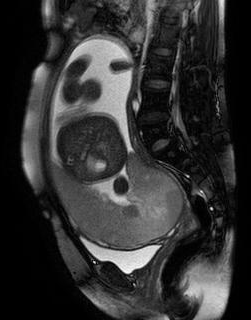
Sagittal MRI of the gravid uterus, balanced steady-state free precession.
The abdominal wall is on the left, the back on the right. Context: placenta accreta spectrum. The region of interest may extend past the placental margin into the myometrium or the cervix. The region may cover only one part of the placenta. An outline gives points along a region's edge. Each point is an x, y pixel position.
Measurements: The region of interest for placenta accreta spans about 30% of the picture's height. It fills about 10% of the picture.
Region of interest for placenta accreta: outline 129,154 152,159 175,177 198,224 192,233 169,244 115,249 91,240 68,217 53,182 51,164 117,204 134,205 137,200 128,175.